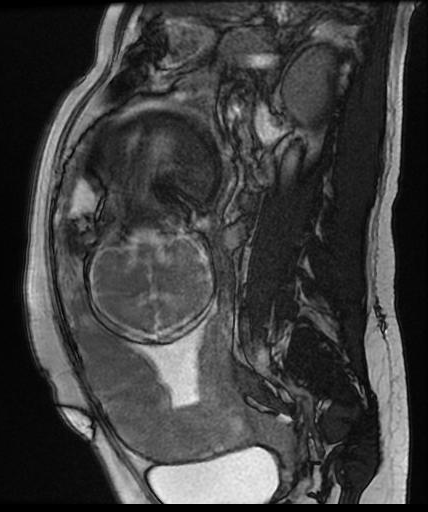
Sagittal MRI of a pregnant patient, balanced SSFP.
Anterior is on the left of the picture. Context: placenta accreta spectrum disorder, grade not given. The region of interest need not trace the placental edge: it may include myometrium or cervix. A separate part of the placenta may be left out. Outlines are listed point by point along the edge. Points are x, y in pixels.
The placenta accreta region of interest takes up about 8% of the picture's area. From top to bottom the region covers roughly 35% of the picture.
Placenta accreta region of interest: outline 77,284 101,327 156,370 152,378 165,388 169,410 184,410 200,398 201,348 216,321 223,323 235,391 248,409 290,423 295,450 282,458 247,443 165,465 125,448 102,417 70,337 67,317.